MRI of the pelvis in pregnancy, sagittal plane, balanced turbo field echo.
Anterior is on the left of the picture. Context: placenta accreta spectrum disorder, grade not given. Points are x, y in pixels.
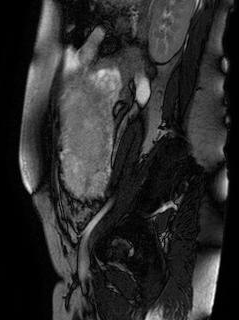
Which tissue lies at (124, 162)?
Iliopsoas muscle.
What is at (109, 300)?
Hip or thigh muscle.
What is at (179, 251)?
Gluteal muscle.
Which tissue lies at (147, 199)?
Hip bone.
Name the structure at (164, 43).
Maternal kidney.